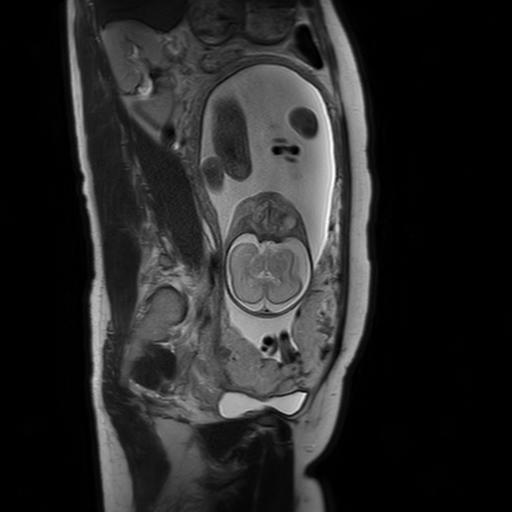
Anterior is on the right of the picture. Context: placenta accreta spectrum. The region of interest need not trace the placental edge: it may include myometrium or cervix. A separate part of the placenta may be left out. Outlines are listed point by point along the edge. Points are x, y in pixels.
Placental MRI, sagittal, single-shot TSE.
The placenta accreta region of interest fills about 4% of the picture.
{"placenta accreta region of interest": "outline 334,239 293,325 299,346 293,361 284,366 262,361 258,351 227,325 218,304 190,367 201,388 230,389 266,400 316,383 332,354 338,325 341,250"}